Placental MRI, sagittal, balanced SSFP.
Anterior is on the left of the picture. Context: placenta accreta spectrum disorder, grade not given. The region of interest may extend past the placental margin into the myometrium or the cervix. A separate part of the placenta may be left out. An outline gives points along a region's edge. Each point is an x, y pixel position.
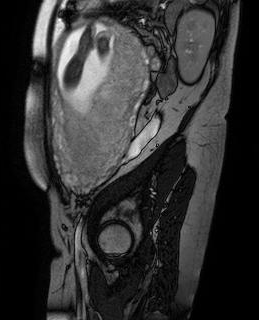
Placental region of interest: outline (118, 23) (142, 40) (148, 64) (147, 90) (119, 165) (99, 187) (88, 194) (75, 194) (57, 173) (51, 147) (53, 75) (66, 107) (86, 112) (107, 77).
The region takes up about 11% of the picture's area. It spans about 55% of the picture's height.